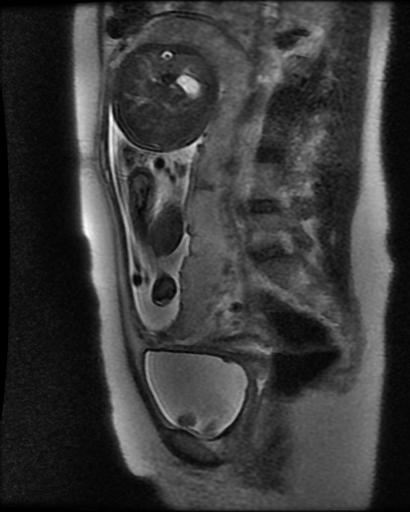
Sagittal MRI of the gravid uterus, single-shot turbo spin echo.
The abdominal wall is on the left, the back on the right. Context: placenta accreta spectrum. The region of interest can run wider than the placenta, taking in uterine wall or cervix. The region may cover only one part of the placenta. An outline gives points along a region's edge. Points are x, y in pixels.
The placental region of interest spans about 70% of the picture's height. It is at most about 20% as thick as it is long.
{"placental region of interest": "outline (168, 12) (219, 21) (250, 56) (254, 94) (226, 203) (244, 267) (246, 312) (276, 341) (262, 376) (223, 350) (164, 345) (180, 317) (183, 261) (193, 249) (188, 195) (227, 88) (207, 45) (146, 41) (157, 14)"}